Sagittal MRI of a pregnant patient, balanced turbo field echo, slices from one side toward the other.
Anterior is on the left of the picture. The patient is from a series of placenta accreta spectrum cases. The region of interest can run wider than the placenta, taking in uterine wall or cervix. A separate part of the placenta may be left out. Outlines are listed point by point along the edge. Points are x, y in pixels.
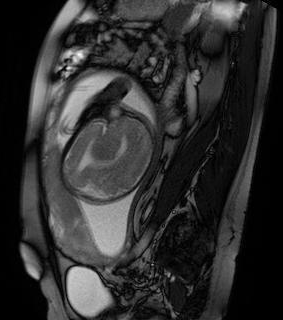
Image 1: placental region of interest, outline (53, 144) (58, 177) (65, 191) (78, 203) (80, 215) (95, 249) (108, 257) (118, 257) (115, 263) (99, 266) (71, 259) (56, 244) (47, 211) (41, 170) (44, 151).
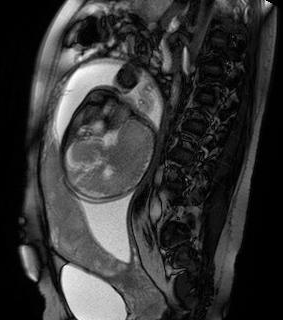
Image 2: region of interest, outline (50, 142) (60, 180) (80, 207) (92, 242) (127, 266) (133, 241) (149, 278) (161, 290) (160, 316) (141, 315) (106, 280) (66, 260) (51, 246) (38, 179) (41, 158).
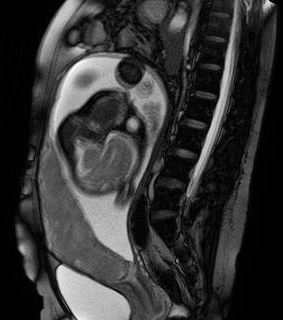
Image 3: region of interest, outline (45, 135) (90, 232) (107, 249) (130, 263) (134, 263) (141, 255) (147, 272) (165, 292) (165, 305) (157, 316) (143, 317) (134, 310) (126, 295) (106, 282) (73, 269) (51, 254) (38, 190) (40, 152).
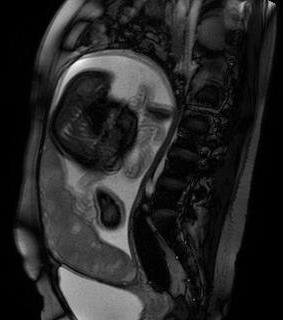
Image 4: region of interest, outline (47, 140) (58, 158) (71, 212) (91, 223) (97, 241) (119, 248) (136, 264) (132, 282) (105, 283) (52, 257) (42, 234) (39, 193) (39, 167).
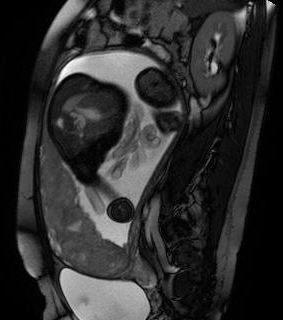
Image 5: region of interest, outline (43, 136) (75, 188) (75, 207) (85, 213) (101, 239) (128, 248) (132, 265) (126, 273) (114, 277) (85, 275) (55, 254) (47, 238) (39, 190) (38, 154).
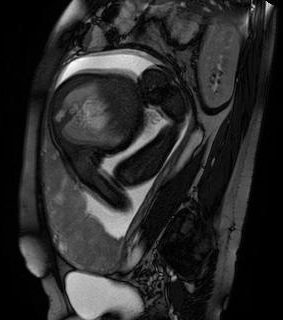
Image 6: region of interest, outline (47, 132) (61, 170) (82, 198) (81, 212) (94, 218) (104, 233) (115, 238) (124, 236) (122, 262) (115, 272) (81, 270) (67, 262) (53, 243) (41, 167).
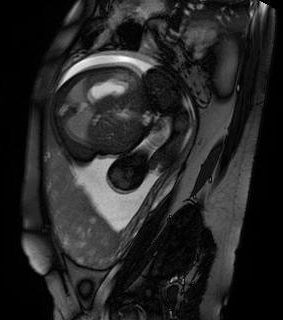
Image 7: region of interest, outline (49, 128) (70, 172) (72, 187) (84, 191) (91, 209) (106, 226) (119, 233) (130, 221) (137, 221) (132, 239) (109, 266) (99, 269) (77, 263) (54, 232) (45, 201) (44, 157).
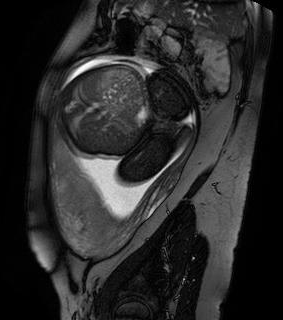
Image 8: region of interest, outline (52, 128) (56, 130) (62, 147) (77, 167) (78, 175) (94, 188) (99, 204) (111, 218) (118, 221) (127, 219) (139, 205) (143, 205) (131, 240) (103, 261) (89, 261) (77, 255) (68, 246) (54, 217) (47, 170) (47, 150).
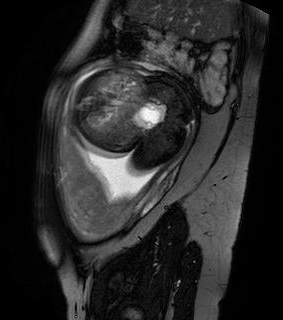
Image 9: region of interest, outline (61, 133) (95, 177) (107, 202) (134, 198) (132, 215) (114, 236) (93, 244) (76, 236) (59, 186) (56, 135).
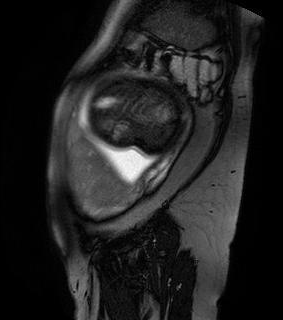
Image 10: region of interest, outline (72, 122) (116, 175) (126, 183) (142, 178) (140, 195) (124, 212) (105, 219) (91, 217) (77, 201) (65, 149) (66, 129).